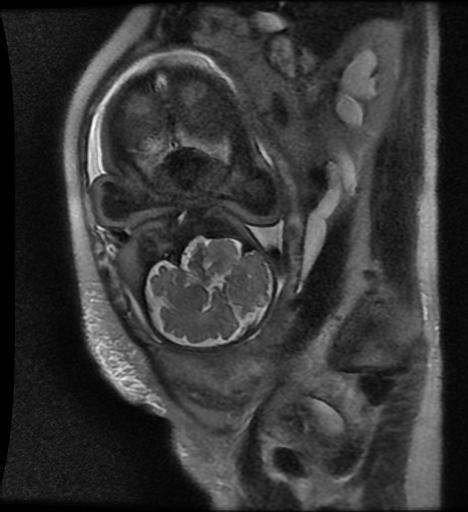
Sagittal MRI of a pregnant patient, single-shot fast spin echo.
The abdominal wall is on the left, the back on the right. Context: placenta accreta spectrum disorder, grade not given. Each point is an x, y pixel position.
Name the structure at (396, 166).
Paraspinal muscle.
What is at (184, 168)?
Fetal trunk.
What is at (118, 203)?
Fetal limb.
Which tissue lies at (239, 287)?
Fetal brain.